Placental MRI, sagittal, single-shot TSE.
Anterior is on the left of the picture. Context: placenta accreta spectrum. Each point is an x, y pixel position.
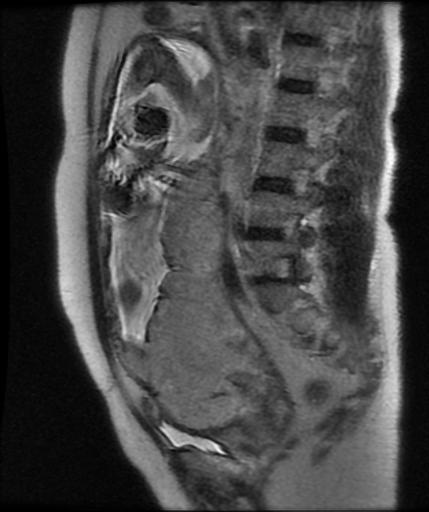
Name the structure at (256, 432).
Cervix.
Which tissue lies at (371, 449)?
Subcutaneous fat.